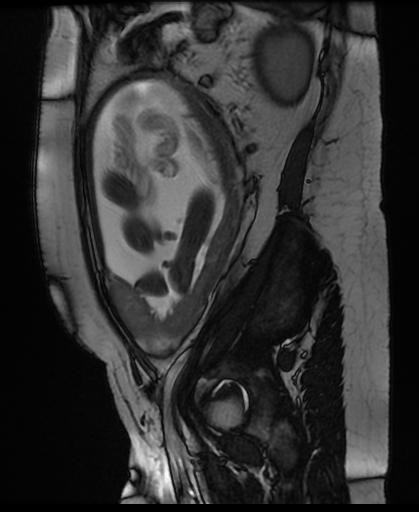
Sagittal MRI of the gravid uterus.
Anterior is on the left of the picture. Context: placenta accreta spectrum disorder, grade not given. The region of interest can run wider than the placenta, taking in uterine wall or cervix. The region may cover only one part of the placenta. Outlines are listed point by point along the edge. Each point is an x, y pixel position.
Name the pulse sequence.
Balanced turbo field echo.
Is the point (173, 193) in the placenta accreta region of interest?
No, it is outside.
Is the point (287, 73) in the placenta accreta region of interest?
No, it lies outside the region.
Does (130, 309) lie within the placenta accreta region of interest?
Yes, it is inside.
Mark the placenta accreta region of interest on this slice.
Placenta accreta region of interest: outline 232,196 242,198 238,227 201,315 166,355 152,355 136,345 119,320 106,292 105,272 113,273 132,287 161,322 179,303 196,294 195,285.